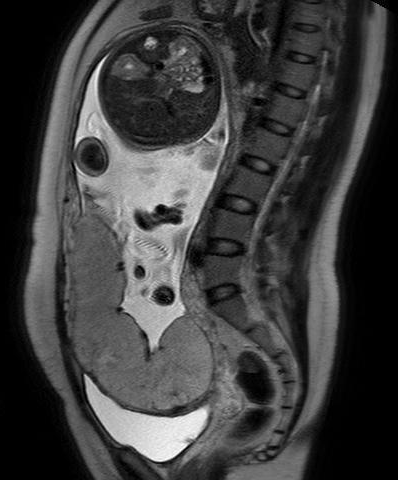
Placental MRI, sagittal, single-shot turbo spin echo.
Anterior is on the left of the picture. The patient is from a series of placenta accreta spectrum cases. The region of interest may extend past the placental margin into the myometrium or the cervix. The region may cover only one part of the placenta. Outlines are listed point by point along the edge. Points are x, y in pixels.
Placenta accreta region of interest: outline 83,216 97,218 117,236 117,266 125,285 115,309 144,335 146,357 159,350 180,318 207,318 228,366 225,391 192,410 148,414 124,406 89,378 64,333 61,254.
From top to bottom the region covers roughly 40% of the picture. It is at most about 30% as thick as it is long.